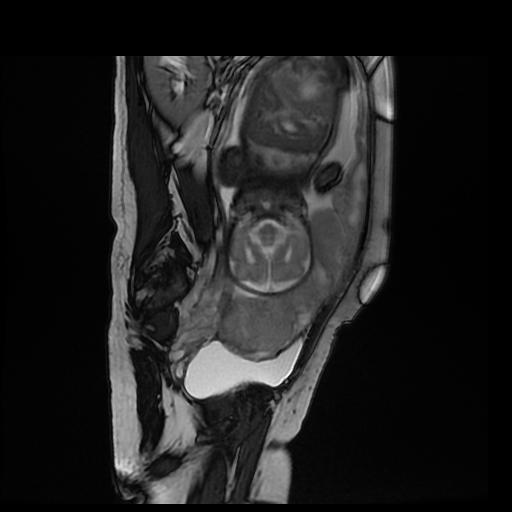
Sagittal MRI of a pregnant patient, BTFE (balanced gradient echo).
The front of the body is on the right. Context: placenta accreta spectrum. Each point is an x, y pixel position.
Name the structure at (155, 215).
Paraspinal muscle.
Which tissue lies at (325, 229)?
Placenta.
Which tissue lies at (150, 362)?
Gluteal muscle.
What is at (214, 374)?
Maternal bladder.
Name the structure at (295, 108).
Fetal trunk.